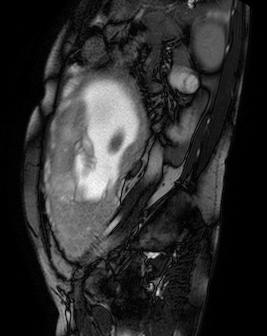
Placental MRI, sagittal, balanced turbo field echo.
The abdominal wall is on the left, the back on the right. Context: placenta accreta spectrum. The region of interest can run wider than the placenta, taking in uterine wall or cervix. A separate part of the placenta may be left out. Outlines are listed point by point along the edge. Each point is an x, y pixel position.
- At its thickest the placenta accreta region of interest measures about 30% of its long extent.
- From top to bottom the region covers roughly 45% of the picture.
Position of the placenta accreta region of interest: outline 84,101 86,131 72,150 70,163 76,188 85,200 96,200 111,187 122,189 94,244 82,257 66,259 46,215 44,172 51,121 58,112.